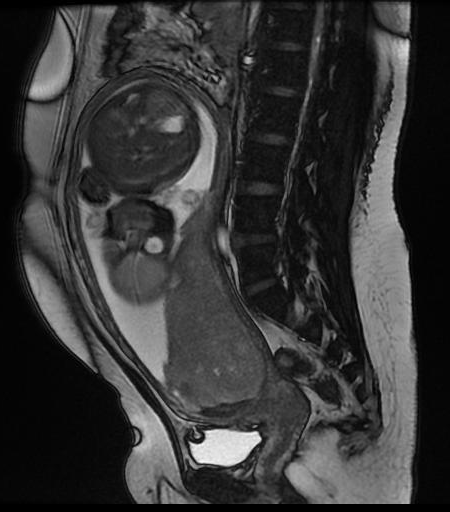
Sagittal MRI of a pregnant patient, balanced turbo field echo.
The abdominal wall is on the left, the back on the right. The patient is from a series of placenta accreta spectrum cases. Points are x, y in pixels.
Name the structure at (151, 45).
Maternal bowel.
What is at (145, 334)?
Amniotic fluid.
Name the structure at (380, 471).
Subcutaneous fat.
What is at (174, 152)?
Fetal trunk.
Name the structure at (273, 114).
Maternal vertebral body.